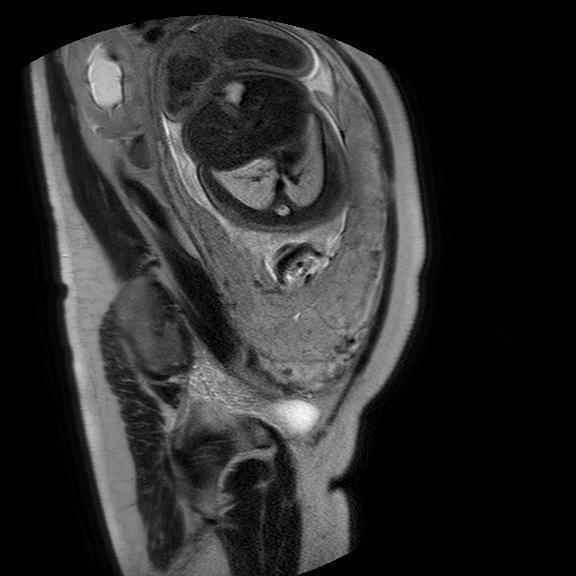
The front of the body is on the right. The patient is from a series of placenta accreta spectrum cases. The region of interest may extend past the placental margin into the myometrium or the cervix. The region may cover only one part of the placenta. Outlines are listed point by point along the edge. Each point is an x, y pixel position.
Placental MRI, sagittal, single-shot fast spin echo.
Region of interest for placenta accreta: outline (336, 63) (352, 201) (341, 250) (314, 283) (294, 293) (268, 284) (206, 213) (183, 204) (178, 214) (273, 382) (319, 391) (356, 358) (384, 295) (390, 209) (372, 110).
The region fills about 7% of the picture.